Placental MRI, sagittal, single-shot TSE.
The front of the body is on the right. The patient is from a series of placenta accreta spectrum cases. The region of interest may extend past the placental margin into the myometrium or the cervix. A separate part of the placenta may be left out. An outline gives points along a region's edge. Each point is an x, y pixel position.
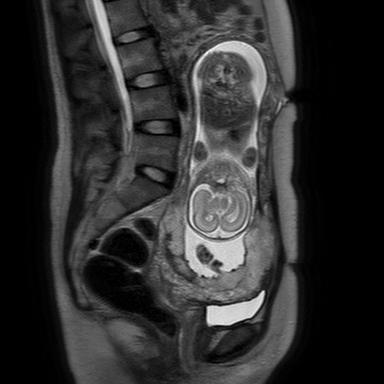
The region of interest for placenta accreta spans about 35% of the picture's height. It fills about 5% of the picture.
{"region of interest for placenta accreta": "outline (187, 171) (181, 171) (164, 213) (151, 258) (151, 284) (165, 299) (184, 307) (249, 297) (270, 272) (274, 257) (275, 236) (267, 173) (258, 217) (245, 239) (247, 253) (243, 266) (215, 279) (200, 279) (193, 276) (183, 253) (182, 213) (188, 188)"}